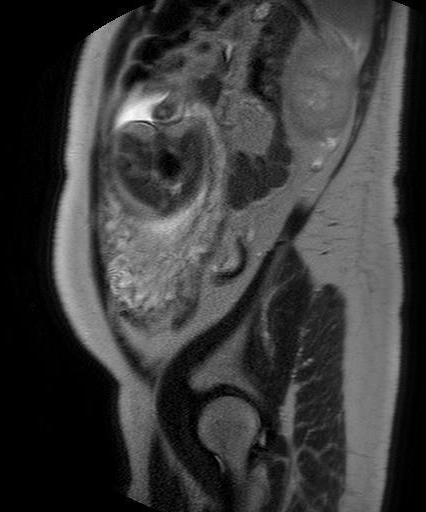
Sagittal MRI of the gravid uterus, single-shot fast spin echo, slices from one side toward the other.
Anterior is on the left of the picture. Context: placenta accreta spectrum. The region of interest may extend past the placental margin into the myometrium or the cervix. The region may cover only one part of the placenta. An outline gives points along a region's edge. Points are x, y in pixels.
Image 1: placental region of interest, outline 219,199 219,230 182,314 163,329 128,317 105,271 102,204 131,227 174,243 188,237.
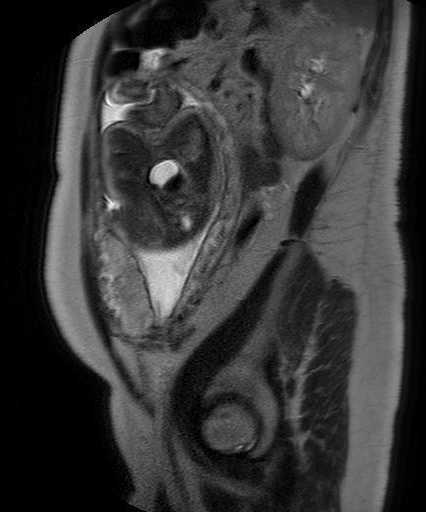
Image 2: region of interest, outline 231,217 228,239 223,241 211,263 200,294 162,340 129,338 110,326 97,266 105,232 108,231 133,259 144,283 152,320 159,325 173,312 201,244.
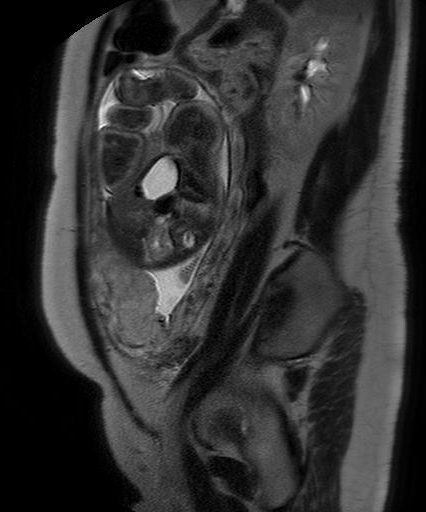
Image 3: region of interest, outline 93,216 104,223 126,260 152,279 158,293 159,317 165,323 169,322 175,305 199,277 220,243 236,231 190,330 166,356 139,358 117,343 87,275.
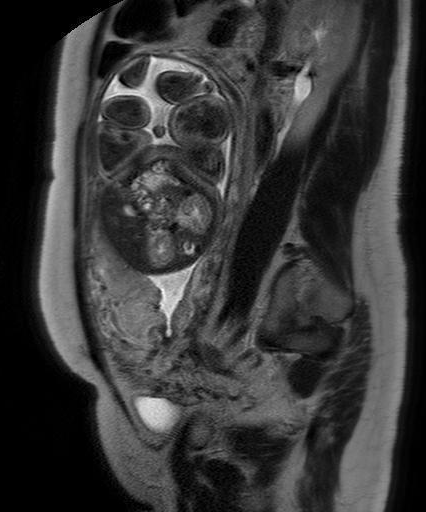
Image 4: region of interest, outline 98,209 101,239 154,285 152,299 164,315 169,336 175,331 173,313 182,302 195,266 225,246 193,337 197,358 217,374 217,385 205,401 175,401 145,390 116,362 98,329 86,287 88,249.
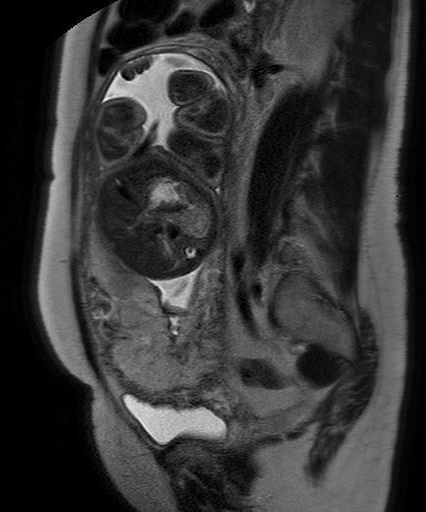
Image 5: region of interest, outline 91,209 109,255 150,286 171,332 180,325 198,271 223,249 226,284 216,325 222,383 194,408 152,406 109,371 79,285.
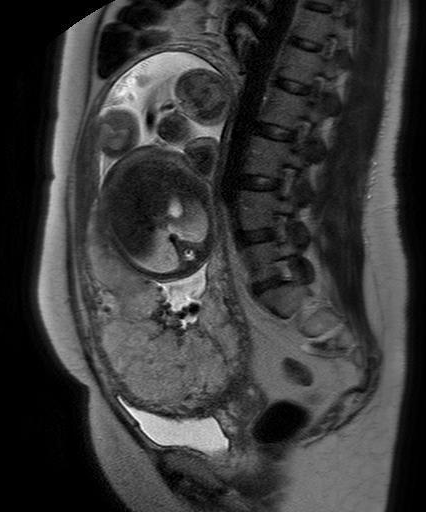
Image 6: region of interest, outline 96,190 106,242 131,272 159,290 159,320 176,331 199,316 207,268 224,237 246,327 244,378 260,396 244,425 225,430 212,413 153,414 127,404 113,388 74,291 80,230.
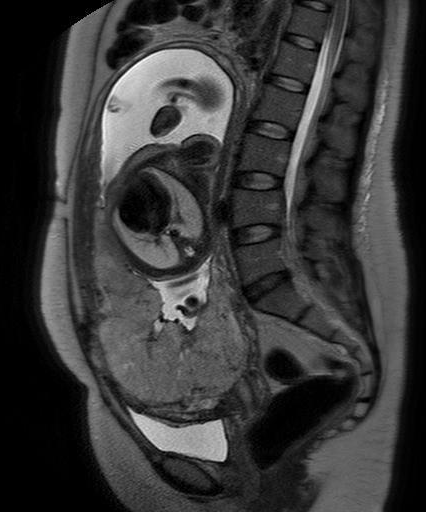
Image 7: region of interest, outline 76,158 123,262 159,299 162,311 147,328 149,337 167,323 194,329 224,242 227,268 252,313 255,367 269,389 263,408 242,428 228,426 223,415 167,423 134,410 97,361 74,266.
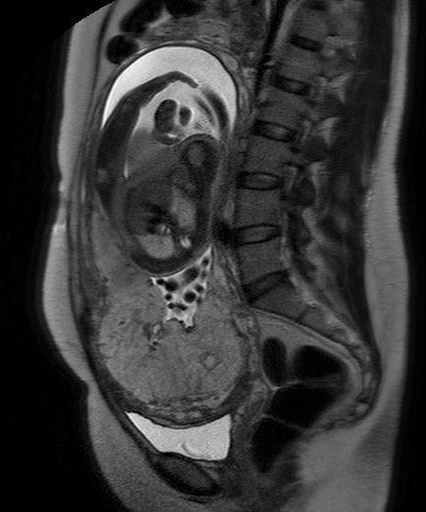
Image 8: region of interest, outline 89,206 127,261 163,295 164,313 150,325 154,334 169,320 185,331 192,327 206,296 215,243 258,335 264,395 257,415 225,410 199,422 168,422 122,398 95,344 100,292 87,252.
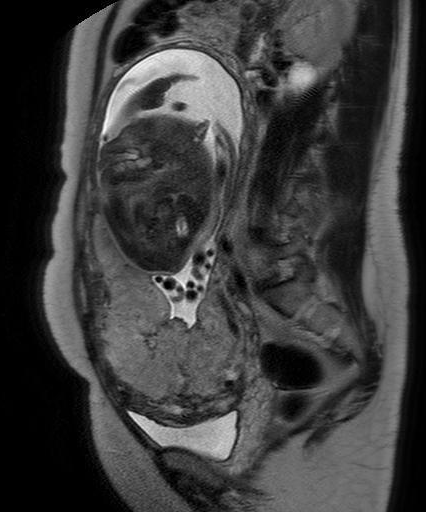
Image 9: region of interest, outline 90,212 122,262 150,277 169,318 184,324 199,320 206,276 221,245 244,286 258,341 258,378 232,408 179,426 125,406 102,361 81,263.
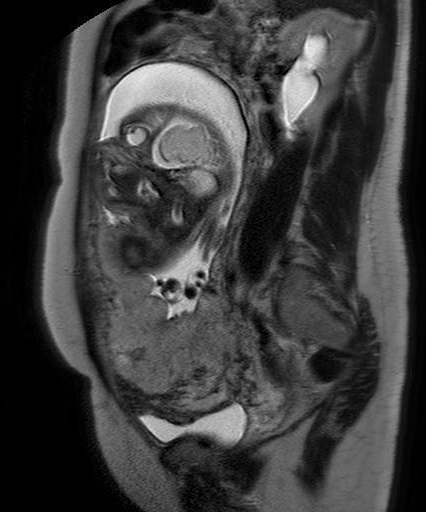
Image 10: region of interest, outline 89,180 108,222 114,261 122,271 151,278 146,295 164,302 165,319 197,310 211,263 223,250 227,296 256,324 260,385 248,404 232,399 188,424 127,404 90,293 84,251.
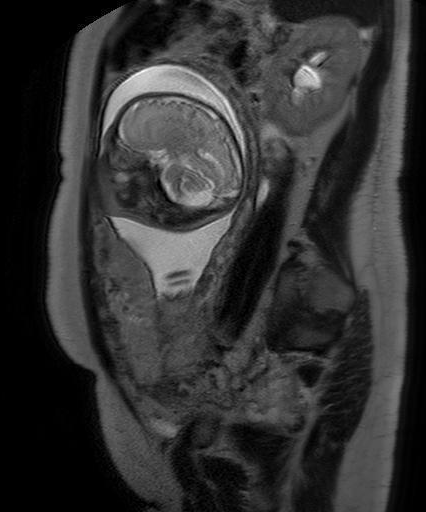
Image 11: region of interest, outline 90,206 149,276 160,311 166,299 192,296 218,239 236,223 213,301 212,360 206,375 187,389 150,395 117,369 92,277.
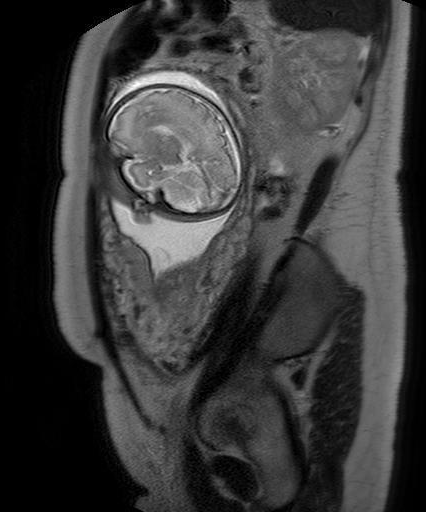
Image 12: region of interest, outline 105,197 114,227 142,252 153,277 173,264 194,259 218,230 254,219 241,256 224,279 206,326 180,372 171,372 147,353 119,319 102,266.